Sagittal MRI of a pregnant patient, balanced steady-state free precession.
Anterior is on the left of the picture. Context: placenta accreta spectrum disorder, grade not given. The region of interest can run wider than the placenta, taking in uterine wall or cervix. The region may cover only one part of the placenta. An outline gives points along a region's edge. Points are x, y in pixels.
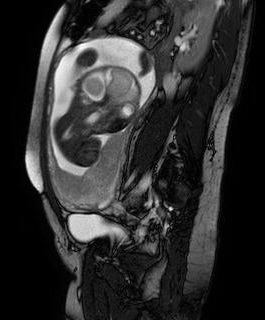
Placenta accreta region of interest: outline 130,123 132,126 121,185 113,213 68,210 57,198 50,180 50,156 59,168 79,177 99,162 100,153 109,139.
- The region spans about 30% of the picture's height.
- It is at most about 40% as thick as it is long.